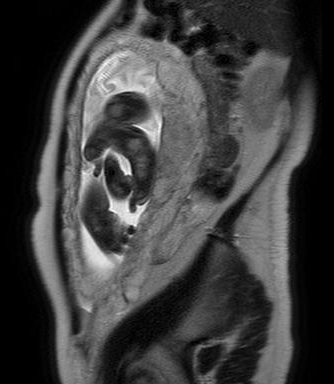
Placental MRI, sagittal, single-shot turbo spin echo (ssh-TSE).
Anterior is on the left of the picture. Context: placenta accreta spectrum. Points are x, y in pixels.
Position of the maternal bowel: (223, 27) and (222, 97).
Position of the maternal kidney: (256, 112).
Position of the placenta: (183, 153).
Position of the iliopsoas muscle: (156, 321).
Position of the gluteal muscle: (244, 358).